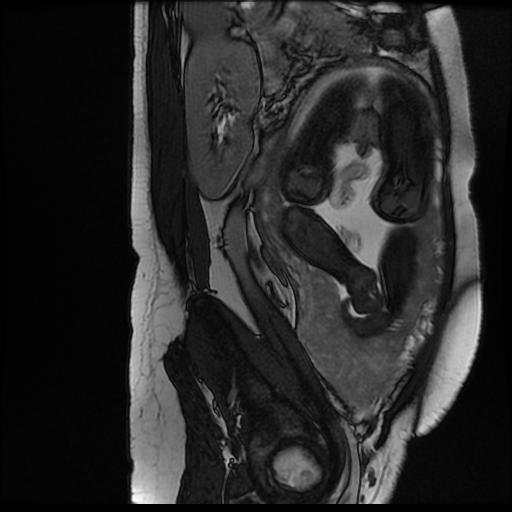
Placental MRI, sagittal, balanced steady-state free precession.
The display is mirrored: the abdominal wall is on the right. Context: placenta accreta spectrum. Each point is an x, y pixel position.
Fetal limb: (322, 130).
Paraspinal muscle: (167, 130) and (180, 226).
Amniotic fluid: (357, 216).
Placenta: (428, 262).
Subcutaneous fat: (166, 429).
Femoral head: (293, 468).